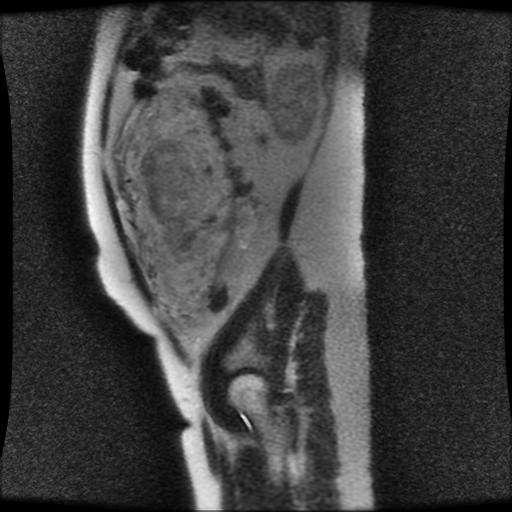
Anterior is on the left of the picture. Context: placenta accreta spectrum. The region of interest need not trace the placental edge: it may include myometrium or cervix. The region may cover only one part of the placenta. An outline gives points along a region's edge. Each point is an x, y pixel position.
MRI of the pelvis in pregnancy, sagittal plane, single-shot turbo spin echo.
The placental region of interest fills about 8% of the picture.
Placental region of interest: outline 163,89 197,98 232,175 230,226 197,315 173,311 148,291 113,184 116,146 137,98.